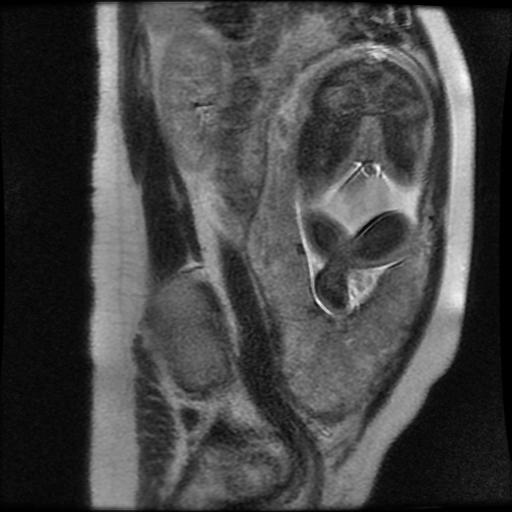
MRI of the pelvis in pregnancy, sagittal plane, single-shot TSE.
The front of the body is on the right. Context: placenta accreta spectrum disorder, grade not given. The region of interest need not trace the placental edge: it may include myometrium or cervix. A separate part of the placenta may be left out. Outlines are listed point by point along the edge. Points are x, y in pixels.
The placental region of interest takes up about 9% of the picture's area. From top to bottom the region covers roughly 70% of the picture.
Position of the placental region of interest: outline (317, 64) (286, 88) (265, 117) (265, 169) (251, 244) (281, 379) (308, 419) (339, 422) (367, 406) (397, 369) (420, 315) (429, 261) (416, 246) (380, 277) (364, 306) (341, 318) (316, 305) (293, 174).